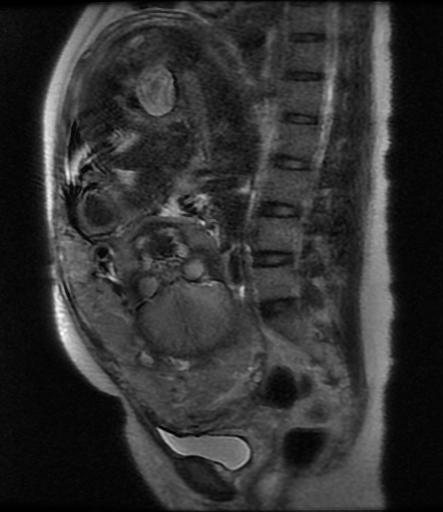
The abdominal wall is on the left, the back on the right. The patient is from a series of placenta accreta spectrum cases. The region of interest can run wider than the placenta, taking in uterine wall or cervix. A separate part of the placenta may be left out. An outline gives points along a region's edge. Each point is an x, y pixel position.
Sagittal MRI of a pregnant patient, single-shot turbo spin echo (ssh-TSE).
Position of the region of interest for placenta accreta: outline (63, 225) (88, 245) (132, 335) (142, 343) (133, 356) (143, 366) (183, 371) (224, 354) (238, 337) (248, 290) (264, 344) (258, 394) (275, 422) (273, 434) (228, 437) (201, 432) (181, 436) (160, 426) (112, 369) (71, 308) (60, 273).
Measurements: The region spans about 40% of the picture's height.